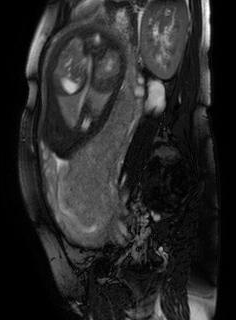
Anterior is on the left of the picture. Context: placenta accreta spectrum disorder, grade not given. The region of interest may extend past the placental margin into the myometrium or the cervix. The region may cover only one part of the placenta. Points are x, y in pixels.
Placental MRI, sagittal, balanced steady-state free precession.
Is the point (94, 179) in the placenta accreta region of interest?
Yes.
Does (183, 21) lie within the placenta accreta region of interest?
No, it is outside.